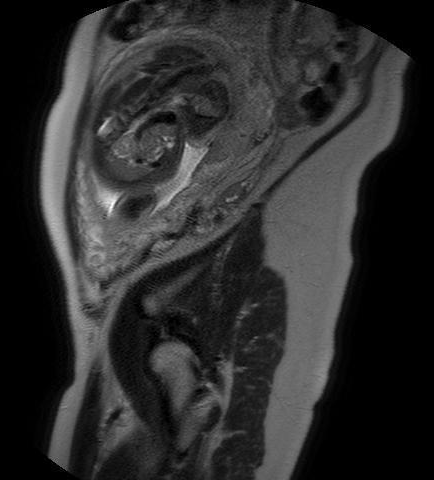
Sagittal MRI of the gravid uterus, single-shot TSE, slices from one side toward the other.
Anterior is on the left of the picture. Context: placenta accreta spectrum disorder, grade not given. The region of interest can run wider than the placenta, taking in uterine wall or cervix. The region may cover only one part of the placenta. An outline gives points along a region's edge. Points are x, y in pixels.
Image 1: placental region of interest, outline 222,34 255,59 272,89 274,110 272,147 247,176 229,180 200,174 234,105 225,64 200,38.
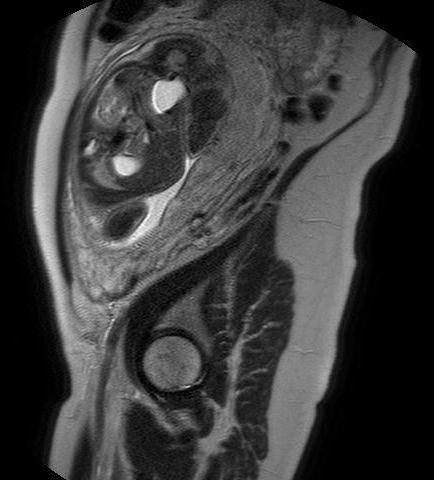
Image 2: region of interest, outline 197,21 228,27 249,40 268,60 280,87 279,137 261,165 212,216 187,235 165,240 159,228 164,214 193,168 220,138 237,88 228,59 217,42 166,31 173,22.
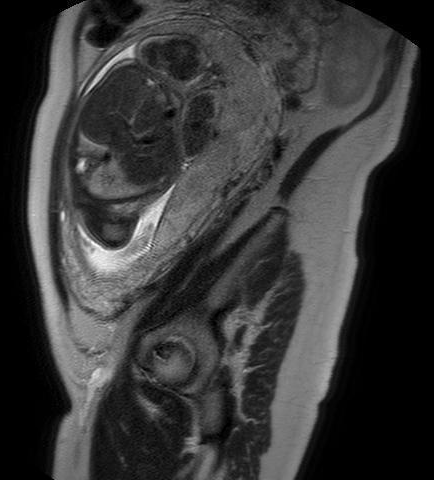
Image 3: region of interest, outline 169,14 209,16 242,35 281,83 282,109 271,144 231,204 163,275 144,284 173,191 214,145 225,110 226,89 208,45 177,32 152,32.
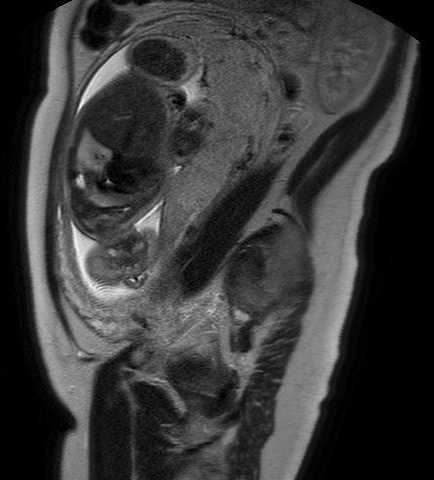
Image 4: region of interest, outline 180,12 219,15 253,33 274,68 282,102 272,137 249,171 220,192 162,266 167,194 217,125 198,48 180,36 143,31 153,20.
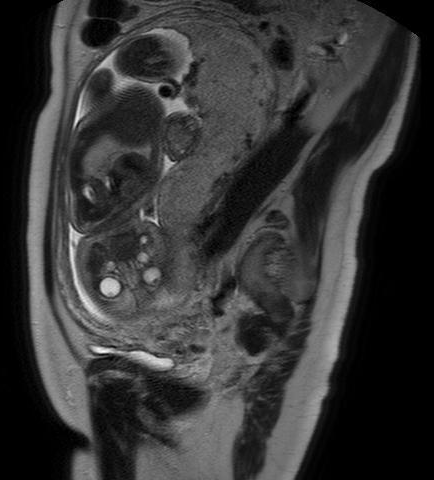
Image 5: region of interest, outline 174,8 221,10 252,34 273,76 274,113 202,230 193,291 184,305 163,311 175,261 159,213 162,183 197,147 203,124 196,52 180,30 156,25 162,11.
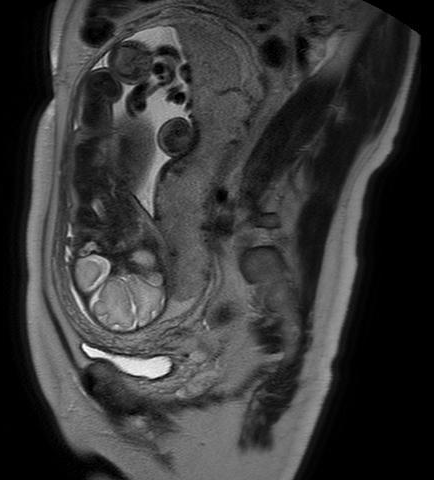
Image 6: region of interest, outline 186,8 242,30 261,61 265,97 215,193 209,236 219,287 182,328 171,320 173,270 157,198 166,169 197,142 195,80 170,18 171,10.
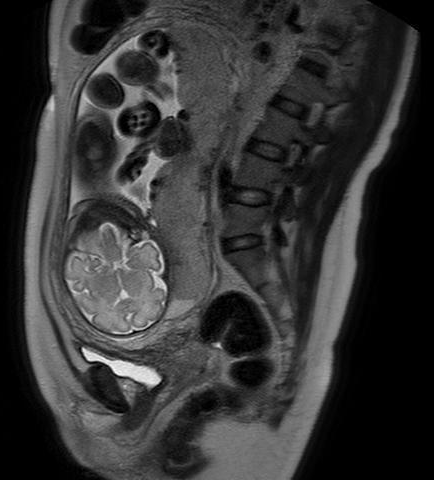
Image 7: region of interest, outline 175,16 226,30 241,44 250,65 248,94 214,162 207,188 216,285 199,307 165,323 173,279 165,239 151,205 151,183 164,166 193,146 191,114 178,93 178,65 170,33.
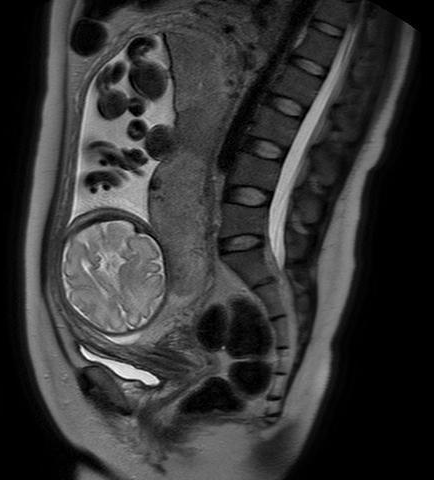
Image 8: region of interest, outline 172,9 195,10 215,20 245,50 242,87 222,130 211,168 212,284 201,303 182,318 174,301 171,262 151,222 149,201 155,176 181,146 175,81 164,34.
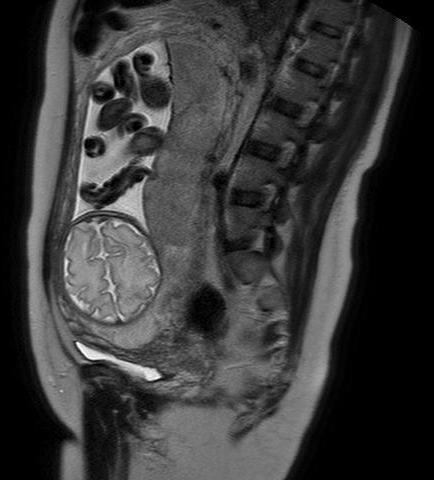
Image 9: region of interest, outline 168,13 198,14 221,32 238,62 238,104 202,189 196,272 175,325 163,261 143,205 149,179 159,174 157,153 172,127.
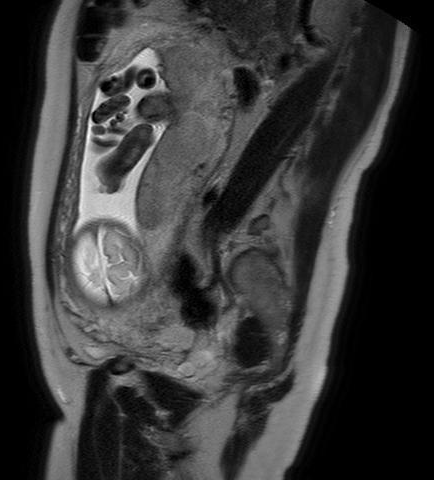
Image 10: region of interest, outline 167,21 224,45 232,115 224,154 158,277 144,245 138,193 149,159 177,118 156,41.
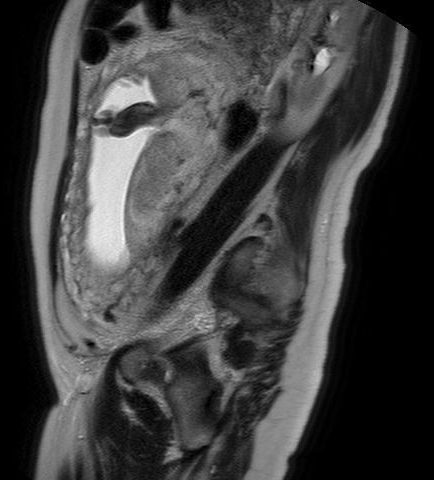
Image 11: region of interest, outline 173,45 212,48 232,59 233,90 208,176 152,251 138,260 126,239 130,181 152,137 175,113 157,97 150,56.